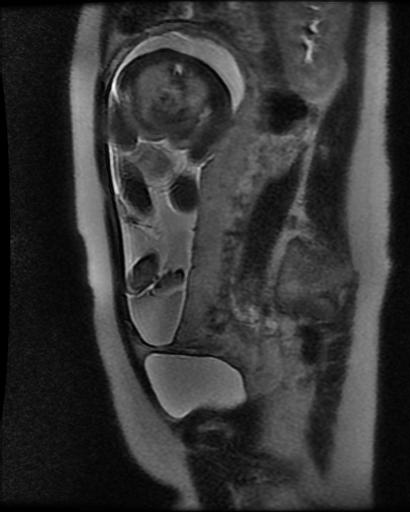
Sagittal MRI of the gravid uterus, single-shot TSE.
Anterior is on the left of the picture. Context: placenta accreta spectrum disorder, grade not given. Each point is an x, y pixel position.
{"fetal brain": "(154, 82)", "maternal bowel": "(285, 108)", "paraspinal muscle": "(325, 197)", "amniotic fluid": "(166, 218)", "gluteal muscle": "(328, 380)", "subcutaneous fat": "(351, 453)", "pubic bone": "(217, 461)"}